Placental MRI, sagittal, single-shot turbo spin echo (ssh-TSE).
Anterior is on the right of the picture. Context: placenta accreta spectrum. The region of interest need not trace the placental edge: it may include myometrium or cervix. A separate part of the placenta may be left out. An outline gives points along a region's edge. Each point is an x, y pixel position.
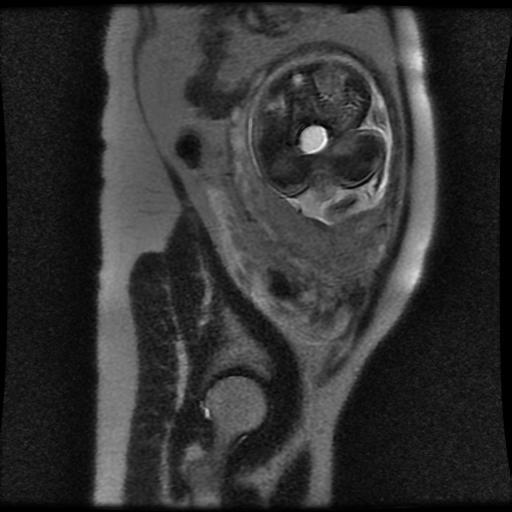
From top to bottom the region of interest for placenta accreta covers roughly 30% of the picture. It is at most about 40% as thick as it is long.
Region of interest for placenta accreta: outline (235, 162) (240, 200) (297, 288) (330, 307) (362, 287) (393, 228) (395, 203) (332, 228) (291, 211).